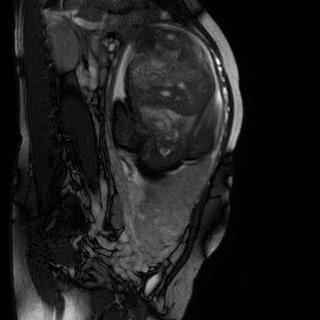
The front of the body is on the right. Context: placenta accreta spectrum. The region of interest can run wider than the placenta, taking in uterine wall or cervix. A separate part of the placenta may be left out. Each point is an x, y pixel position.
Placental MRI, sagittal, BTFE (balanced gradient echo).
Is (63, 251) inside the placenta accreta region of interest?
No.
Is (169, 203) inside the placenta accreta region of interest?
Yes, it is inside.